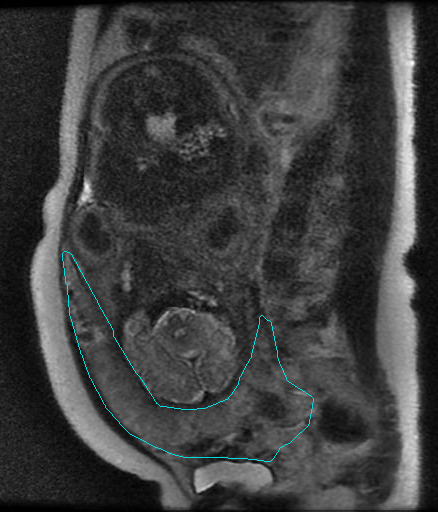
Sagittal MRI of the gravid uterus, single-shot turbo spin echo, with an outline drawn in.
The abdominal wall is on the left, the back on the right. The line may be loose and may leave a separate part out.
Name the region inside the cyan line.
The placenta accreta region of interest. It takes up about 7% of the picture's area. From top to bottom the region covers roughly 40% of the picture.